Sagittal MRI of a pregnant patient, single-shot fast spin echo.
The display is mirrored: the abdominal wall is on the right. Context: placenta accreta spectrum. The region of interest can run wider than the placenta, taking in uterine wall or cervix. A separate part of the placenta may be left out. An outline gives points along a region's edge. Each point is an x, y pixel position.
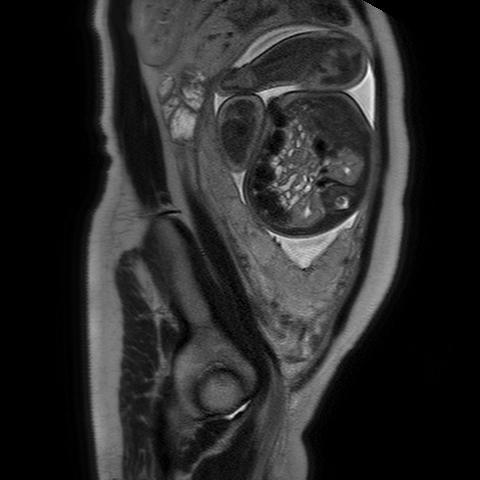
- From top to bottom the placental region of interest covers roughly 55% of the picture.
- It takes up about 6% of the picture's area.
Position of the placental region of interest: outline 210,90 195,139 200,193 221,224 253,298 280,337 277,354 283,362 312,361 324,352 326,333 346,297 361,256 360,221 351,239 345,240 308,277 294,271 246,214 222,174 215,151.